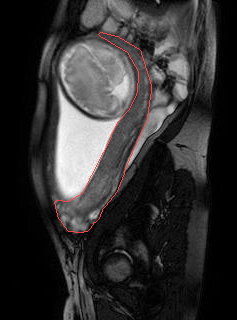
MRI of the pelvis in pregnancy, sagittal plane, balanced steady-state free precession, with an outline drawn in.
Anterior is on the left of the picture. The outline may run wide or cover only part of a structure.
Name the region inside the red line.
The region of interest for placenta accreta. It takes up about 6% of the picture's area.